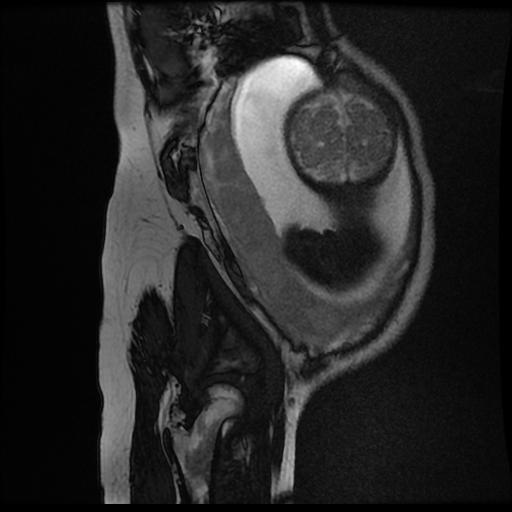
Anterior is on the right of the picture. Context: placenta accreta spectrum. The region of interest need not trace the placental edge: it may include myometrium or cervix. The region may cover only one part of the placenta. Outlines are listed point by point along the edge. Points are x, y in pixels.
MRI of the pelvis in pregnancy, sagittal plane, balanced turbo field echo.
- The region of interest for placenta accreta spans about 55% of the picture's height.
- It takes up about 6% of the picture's area.
Position of the region of interest for placenta accreta: outline 230,80 222,83 202,123 199,167 219,228 245,281 296,350 303,345 307,353 315,355 374,334 400,303 413,270 410,233 398,264 381,288 362,301 327,302 308,291 286,265 234,149 228,128.